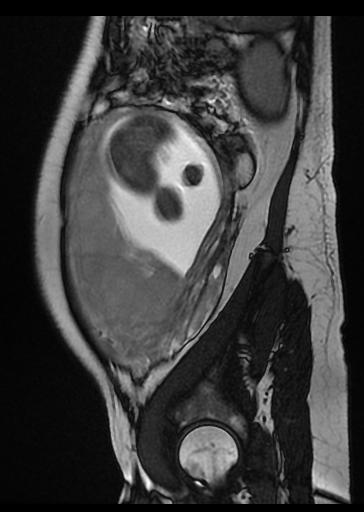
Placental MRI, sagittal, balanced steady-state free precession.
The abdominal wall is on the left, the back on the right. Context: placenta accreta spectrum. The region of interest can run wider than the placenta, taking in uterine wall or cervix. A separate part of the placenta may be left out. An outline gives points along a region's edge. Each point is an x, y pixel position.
Position of the placental region of interest: outline (121, 109) (128, 109) (99, 143) (105, 199) (112, 219) (132, 247) (153, 254) (182, 276) (192, 274) (184, 333) (177, 348) (144, 366) (126, 366) (98, 344) (71, 287) (65, 243) (71, 174) (81, 136).
- The region fills about 9% of the picture.
- From top to bottom the region covers roughly 50% of the picture.